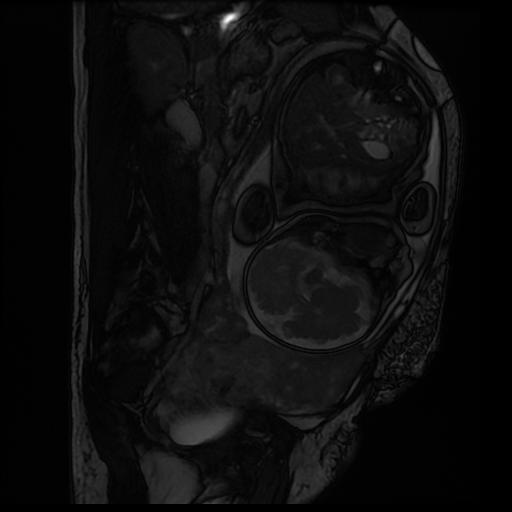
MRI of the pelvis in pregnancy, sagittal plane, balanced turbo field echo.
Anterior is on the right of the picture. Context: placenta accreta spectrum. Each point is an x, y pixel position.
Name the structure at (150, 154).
Iliopsoas muscle.
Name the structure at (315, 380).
Placenta.
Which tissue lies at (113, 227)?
Paraspinal muscle.
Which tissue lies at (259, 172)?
Amniotic fluid.
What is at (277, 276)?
Fetal brain.